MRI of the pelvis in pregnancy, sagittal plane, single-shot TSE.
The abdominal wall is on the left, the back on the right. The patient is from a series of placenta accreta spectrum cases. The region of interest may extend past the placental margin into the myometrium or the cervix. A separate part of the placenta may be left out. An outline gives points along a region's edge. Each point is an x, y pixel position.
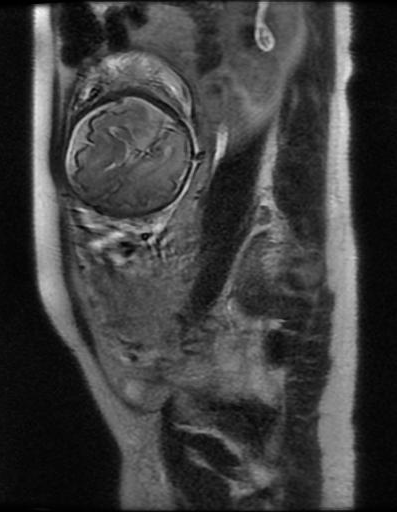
The placenta accreta region of interest spans about 40% of the picture's height.
Position of the placenta accreta region of interest: outline 207,163 197,262 188,297 178,311 176,330 166,349 134,355 122,351 105,332 91,303 69,207 89,250 105,261 131,262 159,238.